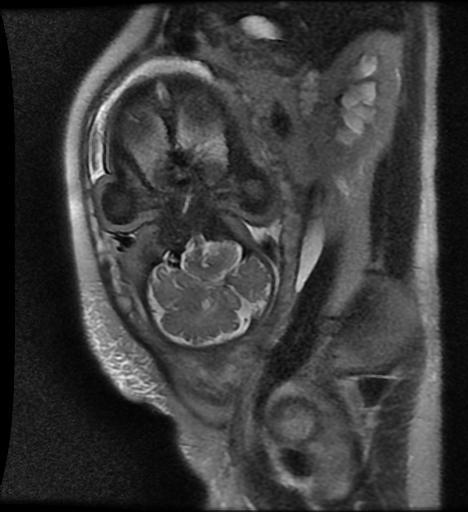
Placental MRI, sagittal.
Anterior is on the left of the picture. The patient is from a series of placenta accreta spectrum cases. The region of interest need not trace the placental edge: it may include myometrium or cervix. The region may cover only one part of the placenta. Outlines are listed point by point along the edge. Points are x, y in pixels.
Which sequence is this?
Single-shot TSE.
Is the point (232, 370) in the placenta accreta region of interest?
Yes, it lies within the region.
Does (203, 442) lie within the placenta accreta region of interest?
No.
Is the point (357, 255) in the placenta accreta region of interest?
No, it lies outside the region.
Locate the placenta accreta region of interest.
Placenta accreta region of interest: outline 279,300 250,378 233,397 207,402 188,389 170,366 159,342 185,354 222,354 241,342.